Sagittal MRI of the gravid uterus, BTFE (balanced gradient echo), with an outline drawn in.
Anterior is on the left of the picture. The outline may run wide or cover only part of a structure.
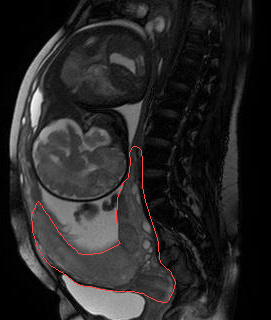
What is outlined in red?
The placental region of interest. It spans about 50% of the picture's height. It fills about 8% of the picture.